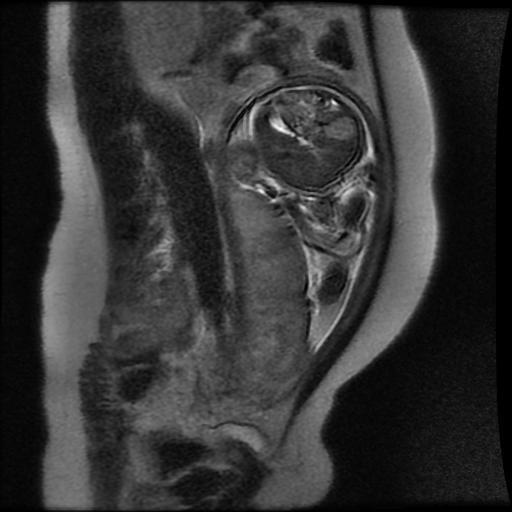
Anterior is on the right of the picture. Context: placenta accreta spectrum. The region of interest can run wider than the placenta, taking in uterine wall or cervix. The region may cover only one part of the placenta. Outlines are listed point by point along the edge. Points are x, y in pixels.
Sagittal MRI of the gravid uterus.
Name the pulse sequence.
Single-shot fast spin echo.
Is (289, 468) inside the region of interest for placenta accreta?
No.
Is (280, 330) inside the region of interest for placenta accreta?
Yes.
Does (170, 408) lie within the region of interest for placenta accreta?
No, it lies outside the region.
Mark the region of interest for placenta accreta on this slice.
Region of interest for placenta accreta: outline 226,185 221,187 237,297 234,388 250,403 267,404 288,394 307,370 304,254 272,202.